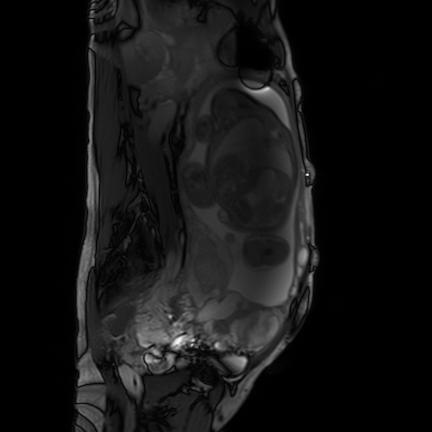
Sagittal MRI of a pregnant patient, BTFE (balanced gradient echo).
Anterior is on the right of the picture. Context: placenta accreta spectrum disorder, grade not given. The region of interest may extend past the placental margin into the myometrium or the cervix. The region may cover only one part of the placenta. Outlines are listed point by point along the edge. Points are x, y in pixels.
- The region of interest for placenta accreta is at most about 40% as thick as it is long.
- From top to bottom the region covers roughly 30% of the picture.
Position of the region of interest for placenta accreta: outline (187, 217) (174, 322) (184, 334) (220, 348) (257, 351) (281, 330) (286, 302) (266, 307) (227, 290) (226, 247) (214, 231).